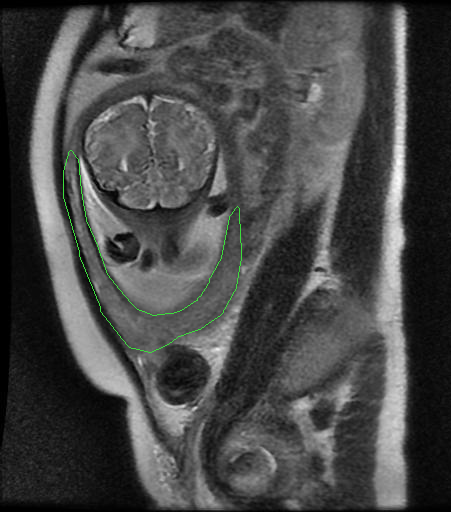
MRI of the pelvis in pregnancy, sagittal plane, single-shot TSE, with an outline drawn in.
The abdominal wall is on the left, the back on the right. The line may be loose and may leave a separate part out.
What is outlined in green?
The placenta accreta region of interest. From top to bottom the region covers roughly 40% of the picture. It takes up about 3% of the picture's area.